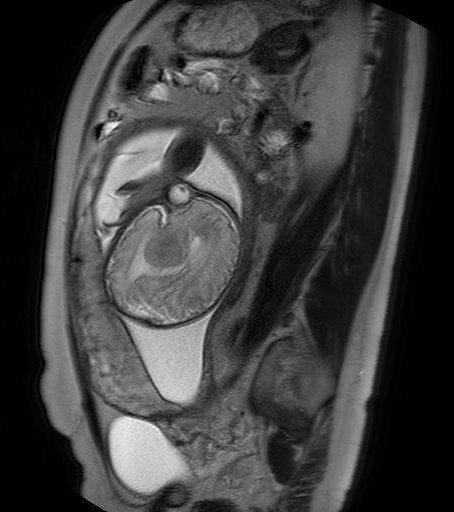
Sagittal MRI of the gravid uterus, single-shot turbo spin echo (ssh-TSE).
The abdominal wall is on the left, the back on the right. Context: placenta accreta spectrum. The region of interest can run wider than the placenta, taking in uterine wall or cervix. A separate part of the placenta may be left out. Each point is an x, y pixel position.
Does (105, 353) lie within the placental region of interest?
Yes.
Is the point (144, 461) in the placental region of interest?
No, it lies outside the region.